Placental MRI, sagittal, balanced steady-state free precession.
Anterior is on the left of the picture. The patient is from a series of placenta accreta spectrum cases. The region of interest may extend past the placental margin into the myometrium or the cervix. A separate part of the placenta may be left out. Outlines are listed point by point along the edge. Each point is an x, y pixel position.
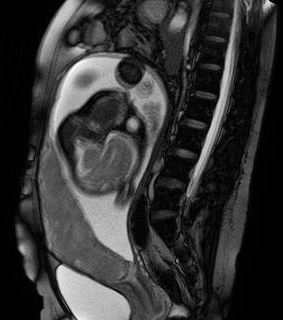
Placental region of interest: outline (45, 135) (90, 232) (107, 249) (130, 263) (134, 263) (141, 255) (147, 272) (165, 292) (165, 305) (157, 316) (143, 317) (134, 310) (126, 295) (106, 282) (73, 269) (51, 254) (38, 190) (40, 152).
Measurements: The region fills about 8% of the picture.